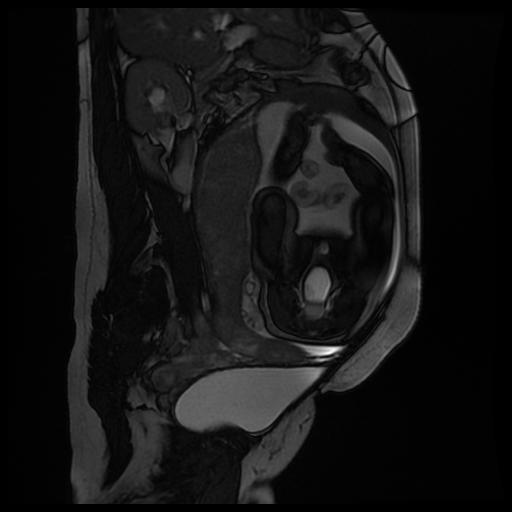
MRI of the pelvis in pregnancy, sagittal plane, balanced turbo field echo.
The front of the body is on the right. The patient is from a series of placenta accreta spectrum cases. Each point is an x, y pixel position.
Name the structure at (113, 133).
Paraspinal muscle.
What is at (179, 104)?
Maternal kidney.
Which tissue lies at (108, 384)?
Gluteal muscle.
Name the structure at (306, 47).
Maternal bowel.
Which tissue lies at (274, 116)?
Amniotic fluid.